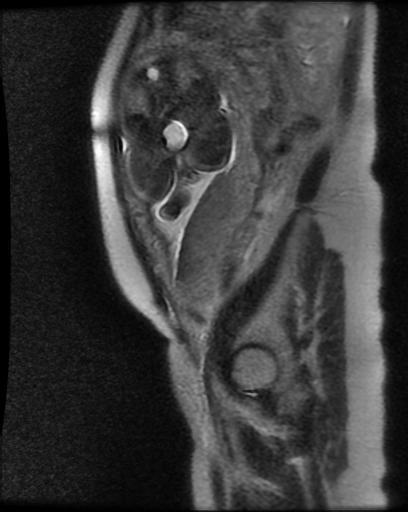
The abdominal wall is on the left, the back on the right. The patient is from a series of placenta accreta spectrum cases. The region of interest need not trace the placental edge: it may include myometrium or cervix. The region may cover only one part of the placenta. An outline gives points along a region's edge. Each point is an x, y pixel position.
Sagittal MRI of a pregnant patient, single-shot turbo spin echo.
Position of the placenta accreta region of interest: outline 247,146 253,149 261,166 254,199 222,264 214,312 180,307 159,280 139,244 123,185 135,199 144,203 163,248 173,287 192,218 215,178 227,171 238,153.
The region fills about 4% of the picture. From top to bottom the region covers roughly 35% of the picture.